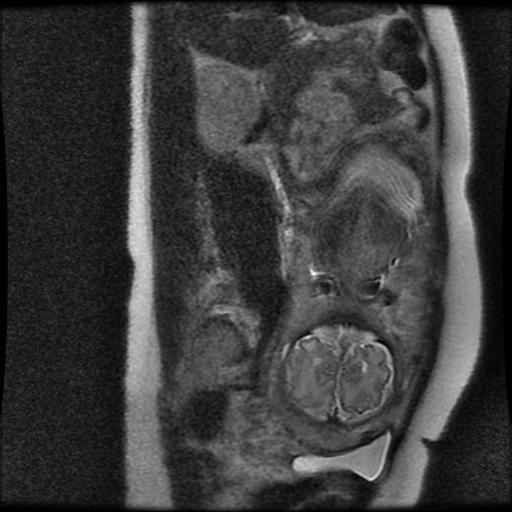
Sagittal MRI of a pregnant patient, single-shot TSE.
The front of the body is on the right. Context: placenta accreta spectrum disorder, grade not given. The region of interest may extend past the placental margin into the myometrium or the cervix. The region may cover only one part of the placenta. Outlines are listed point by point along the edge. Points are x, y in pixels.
Placental region of interest: outline (433, 222) (419, 226) (395, 264) (385, 293) (392, 327) (405, 362) (395, 403) (360, 428) (332, 431) (308, 425) (284, 408) (275, 405) (280, 422) (296, 446) (327, 448) (359, 443) (375, 436) (391, 423) (401, 408) (420, 360) (430, 324).
The region fills about 3% of the picture.